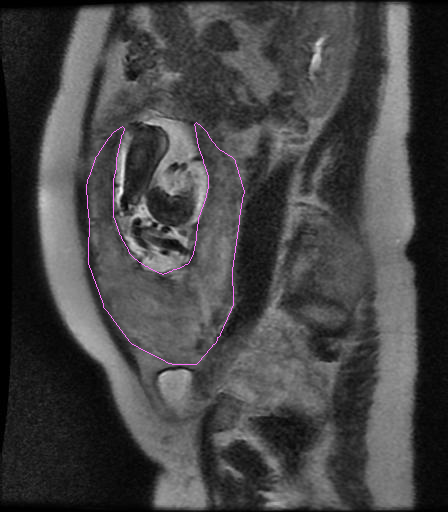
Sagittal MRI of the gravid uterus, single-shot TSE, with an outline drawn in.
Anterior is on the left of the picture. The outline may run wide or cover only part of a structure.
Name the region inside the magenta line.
The region of interest for placenta accreta. It takes up about 8% of the picture's area.